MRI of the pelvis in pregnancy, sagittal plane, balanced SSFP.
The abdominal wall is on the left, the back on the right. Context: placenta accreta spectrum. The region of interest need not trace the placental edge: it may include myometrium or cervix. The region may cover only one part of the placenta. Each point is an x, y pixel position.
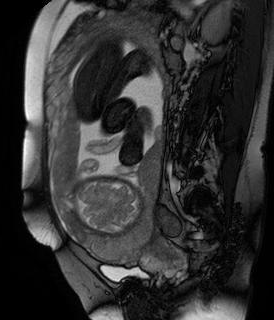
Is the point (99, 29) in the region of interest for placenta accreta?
No.
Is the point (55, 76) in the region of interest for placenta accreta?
No, it lies outside the region.
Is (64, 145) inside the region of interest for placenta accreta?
Yes, it is inside.